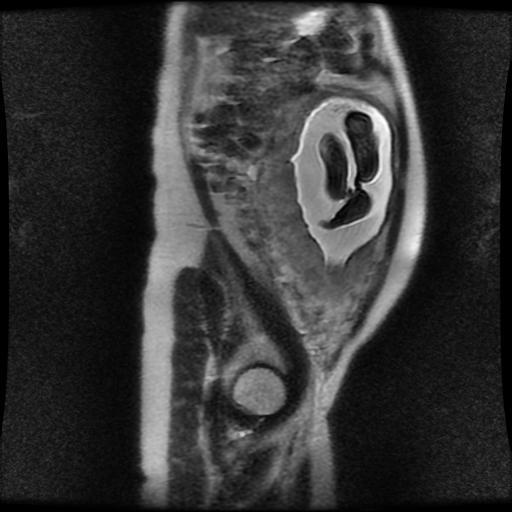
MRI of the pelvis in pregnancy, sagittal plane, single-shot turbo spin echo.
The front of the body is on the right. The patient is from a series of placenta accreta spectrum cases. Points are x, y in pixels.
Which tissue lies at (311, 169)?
Amniotic fluid.
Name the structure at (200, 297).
Gluteal muscle.
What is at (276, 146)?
Placenta.
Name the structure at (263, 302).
Iliopsoas muscle.
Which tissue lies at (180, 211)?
Subcutaneous fat.